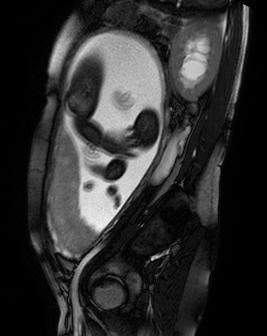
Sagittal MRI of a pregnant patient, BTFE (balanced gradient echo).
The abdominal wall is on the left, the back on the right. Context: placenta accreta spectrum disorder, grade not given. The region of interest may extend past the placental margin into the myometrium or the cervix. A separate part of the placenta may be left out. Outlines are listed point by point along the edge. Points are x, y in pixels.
- At its thickest the placenta accreta region of interest measures about 30% of its long extent.
- From top to bottom the region covers roughly 40% of the picture.
Position of the placenta accreta region of interest: outline 59,124 76,155 77,208 88,228 96,235 87,251 76,259 55,249 44,207 52,143.